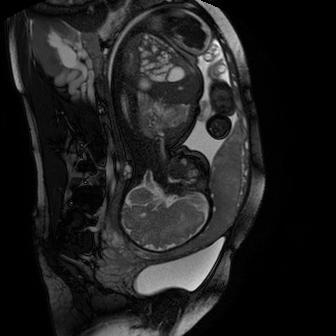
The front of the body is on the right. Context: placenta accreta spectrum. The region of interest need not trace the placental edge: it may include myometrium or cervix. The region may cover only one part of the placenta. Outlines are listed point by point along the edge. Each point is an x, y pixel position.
Sagittal MRI of a pregnant patient, balanced SSFP.
Position of the region of interest for placenta accreta: outline 241,120 214,157 212,186 216,213 210,226 200,236 163,255 146,253 132,246 121,234 116,217 121,188 121,184 117,184 105,214 99,240 101,255 118,266 125,266 145,259 166,259 188,253 221,235 236,218 246,188 249,156 247,134.
The region takes up about 5% of the picture's area. It spans about 45% of the picture's height.